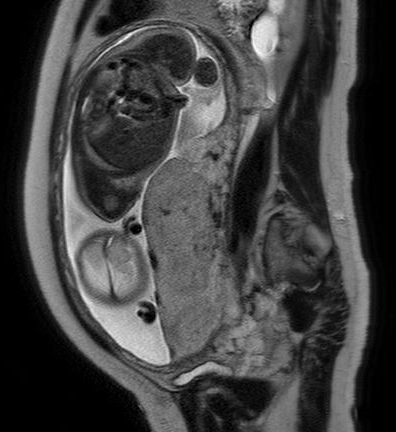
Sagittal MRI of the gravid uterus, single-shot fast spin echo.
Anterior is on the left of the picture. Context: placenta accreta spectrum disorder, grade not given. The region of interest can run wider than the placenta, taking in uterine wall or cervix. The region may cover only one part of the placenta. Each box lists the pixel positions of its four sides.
The placental region of interest fills about 9% of the picture. At its thickest the region measures about 35% of its long extent.
Position of the placental region of interest: box left=144, top=136, right=239, bottom=363.